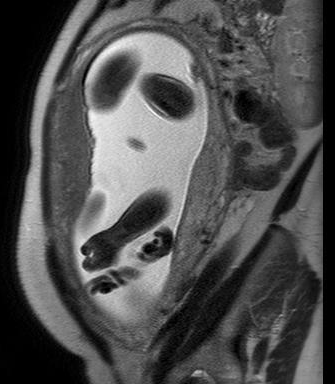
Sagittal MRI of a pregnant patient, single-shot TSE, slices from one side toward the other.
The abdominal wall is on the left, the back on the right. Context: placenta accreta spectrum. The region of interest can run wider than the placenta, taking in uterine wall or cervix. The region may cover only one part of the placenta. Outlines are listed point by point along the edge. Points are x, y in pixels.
Image 1: placenta accreta region of interest, outline 216,136 230,140 232,173 227,200 211,242 185,281 173,291 167,288 167,283 191,173 202,150.
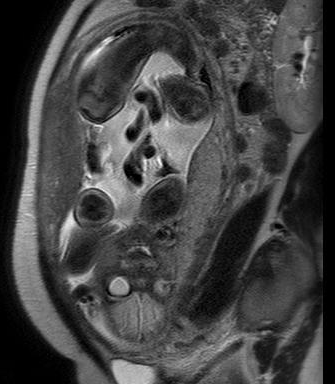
Image 2: region of interest, outline 224,109 234,120 237,151 231,197 205,261 189,286 180,315 176,317 172,309 180,263 179,224 188,203 191,164 194,152.
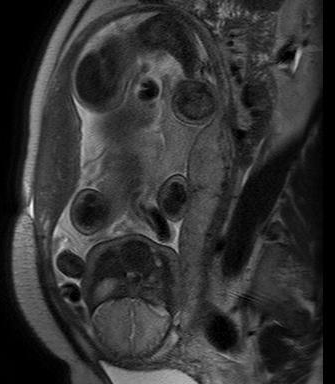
Image 3: region of interest, outline 226,115 235,145 234,175 226,214 208,269 198,321 192,331 198,339 209,344 215,358 198,377 171,365 182,330 184,308 185,270 179,246 193,206 194,189 189,163 194,145 203,130.
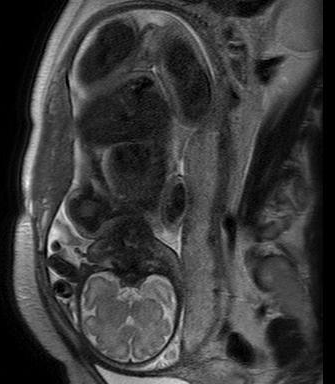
Image 4: region of interest, outline 225,115 228,153 217,234 228,310 220,325 216,355 251,380 194,383 179,372 185,303 182,239 191,193 189,154 191,142.
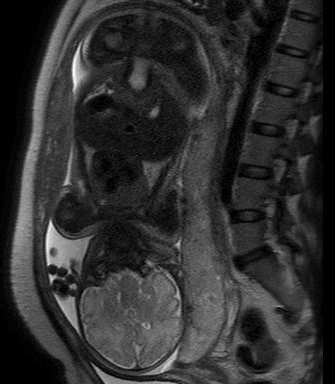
Image 5: region of interest, outline 219,94 225,117 214,191 224,250 240,288 223,350 244,377 225,382 174,380 167,376 190,321 183,243 191,207 186,163 206,110.
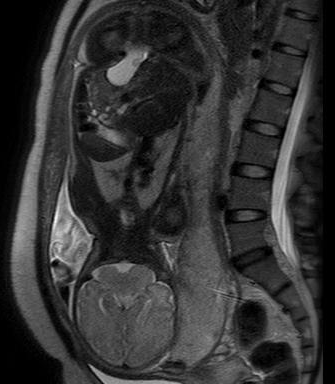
Image 6: region of interest, outline 221,73 228,142 217,193 219,217 236,284 233,353 251,372 237,381 207,381 165,371 179,344 182,320 180,250 190,218 194,123.
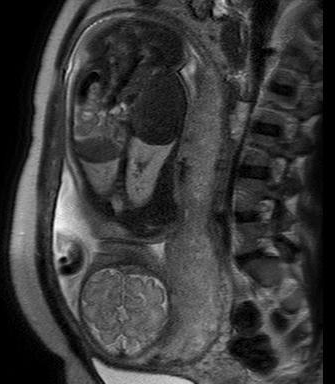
Image 7: region of interest, outline 214,67 226,88 220,223 234,282 228,350 245,377 237,383 195,380 155,365 175,318 169,248 190,211 181,160 195,104.
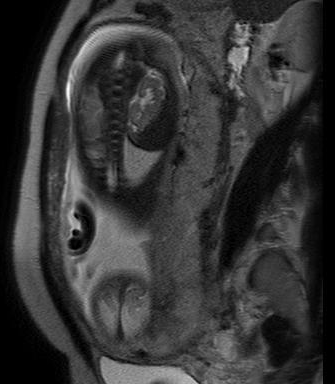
Image 8: region of interest, outline 199,62 214,78 226,122 226,162 212,249 221,299 214,330 229,339 238,361 231,369 215,373 128,352 152,322 150,252 171,208 171,176 182,158.
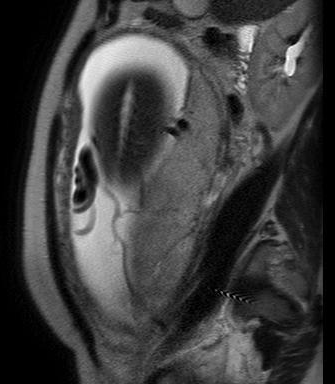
Image 9: region of interest, outline 198,63 220,91 226,127 224,159 185,283 168,309 142,323 134,306 140,217 155,175 180,135 192,103.
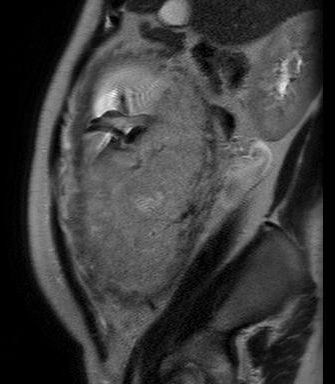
Image 10: region of interest, outline 183,72 205,102 212,128 213,173 199,227 180,263 152,298 132,304 97,292 71,253 56,205 57,156 71,140 88,162 131,148 157,118 173,78.
The region is largest on image 10.